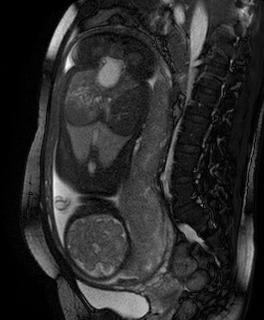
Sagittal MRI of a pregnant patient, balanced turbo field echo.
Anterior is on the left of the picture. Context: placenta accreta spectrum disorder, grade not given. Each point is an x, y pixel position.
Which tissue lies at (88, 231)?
Fetal brain.
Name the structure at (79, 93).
Fetal trunk.
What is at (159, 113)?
Placenta.
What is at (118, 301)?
Maternal bladder.
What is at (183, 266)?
Rectum or sigmoid colon.